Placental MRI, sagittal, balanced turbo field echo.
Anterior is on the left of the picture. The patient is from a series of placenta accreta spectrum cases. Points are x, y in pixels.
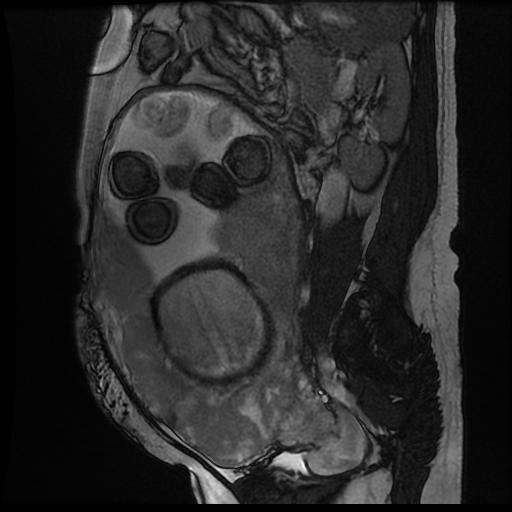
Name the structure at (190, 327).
Fetal brain.
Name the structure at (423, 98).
Paraspinal muscle.
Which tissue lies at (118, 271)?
Placenta.
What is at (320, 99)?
Maternal bowel.
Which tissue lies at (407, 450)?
Gluteal muscle.